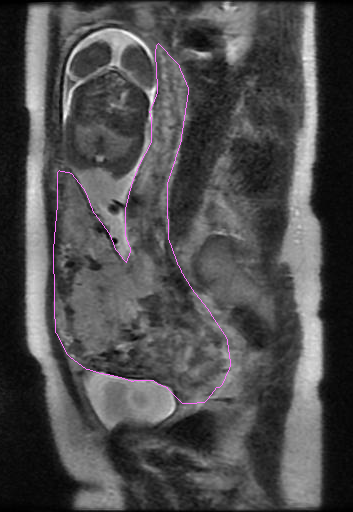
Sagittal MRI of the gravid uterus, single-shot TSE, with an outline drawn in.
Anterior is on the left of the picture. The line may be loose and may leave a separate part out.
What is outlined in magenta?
The placenta accreta region of interest. At its thickest the region measures about 30% of its long extent.